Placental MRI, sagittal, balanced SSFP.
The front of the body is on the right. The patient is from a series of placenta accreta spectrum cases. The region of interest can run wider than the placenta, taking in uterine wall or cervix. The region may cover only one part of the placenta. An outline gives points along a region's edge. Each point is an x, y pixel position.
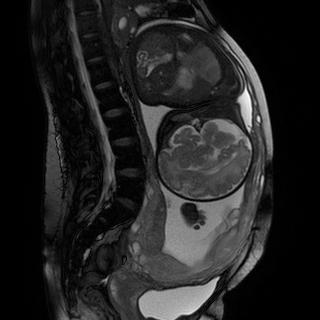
Placenta accreta region of interest: outline 147,154 141,206 125,235 125,251 111,281 117,297 122,299 130,300 153,288 203,283 226,268 245,244 239,227 232,228 217,242 213,264 195,275 188,273 187,265 160,252 166,208.
The region fills about 6% of the picture.